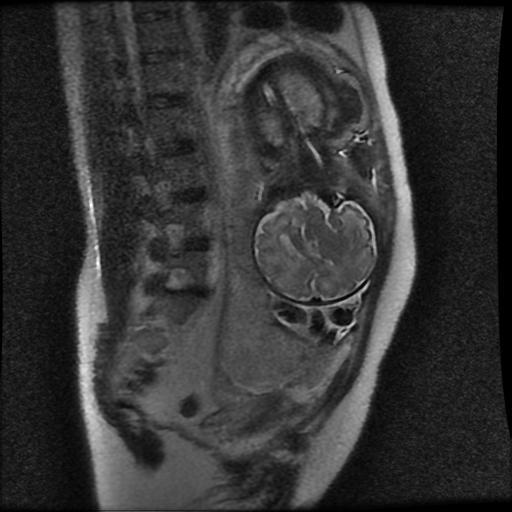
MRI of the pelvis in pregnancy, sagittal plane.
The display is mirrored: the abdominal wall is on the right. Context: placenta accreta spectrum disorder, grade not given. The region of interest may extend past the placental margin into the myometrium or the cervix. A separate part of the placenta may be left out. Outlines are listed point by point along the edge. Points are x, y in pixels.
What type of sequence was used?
Single-shot fast spin echo.
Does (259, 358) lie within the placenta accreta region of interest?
Yes, it lies within the region.
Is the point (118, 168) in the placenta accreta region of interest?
No.
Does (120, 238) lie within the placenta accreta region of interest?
No, it is outside.
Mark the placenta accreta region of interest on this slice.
Placenta accreta region of interest: outline 232,171 223,175 228,310 219,364 225,395 236,400 221,410 215,428 255,438 323,401 344,365 354,325 323,353 281,325 252,263 254,190.